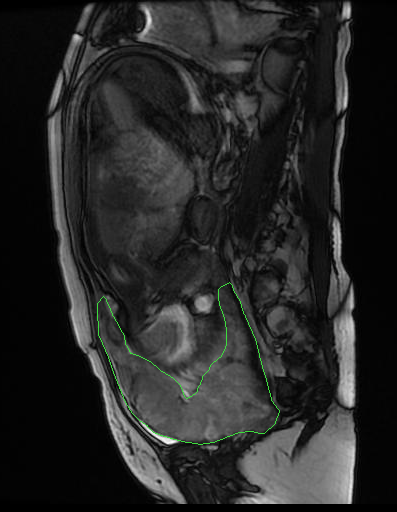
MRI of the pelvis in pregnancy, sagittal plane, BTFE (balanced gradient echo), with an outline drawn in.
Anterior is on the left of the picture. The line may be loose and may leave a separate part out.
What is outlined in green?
The placental region of interest. It spans about 30% of the picture's height.